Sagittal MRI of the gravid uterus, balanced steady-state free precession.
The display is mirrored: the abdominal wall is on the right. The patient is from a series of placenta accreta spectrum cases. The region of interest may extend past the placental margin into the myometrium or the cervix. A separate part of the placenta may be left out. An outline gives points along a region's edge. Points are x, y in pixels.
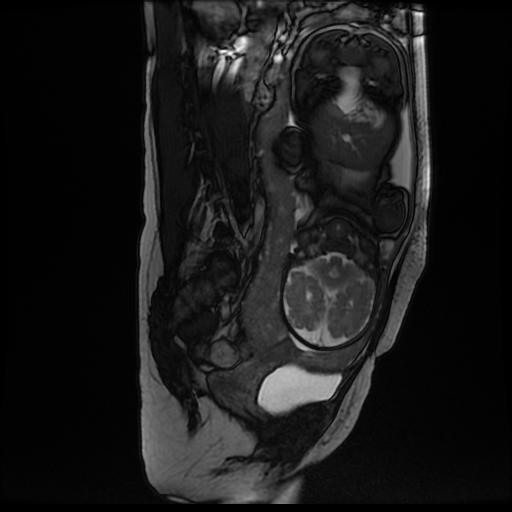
{"region of interest for placenta accreta": "outline 280,89 275,106 258,119 255,136 266,203 265,231 256,257 256,273 244,305 250,357 239,365 206,374 218,406 232,411 250,411 254,392 278,366 290,362 309,370 342,371 366,342 328,353 303,351 291,341 282,326 277,306 291,202 289,184 275,169 268,149 271,135 285,113"}
The region is at most about 15% as thick as it is long. From top to bottom the region covers roughly 65% of the picture.